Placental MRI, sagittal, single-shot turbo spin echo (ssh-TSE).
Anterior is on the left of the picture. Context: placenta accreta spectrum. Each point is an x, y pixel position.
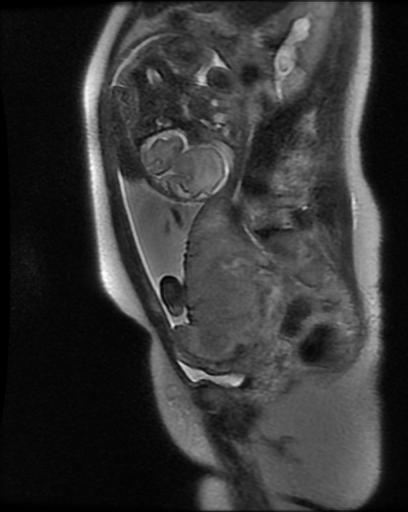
Fetal brain: (209, 171).
Subcutaneous fat: (363, 222) and (187, 428).
Gluteal muscle: (353, 386), (315, 414) and (319, 474).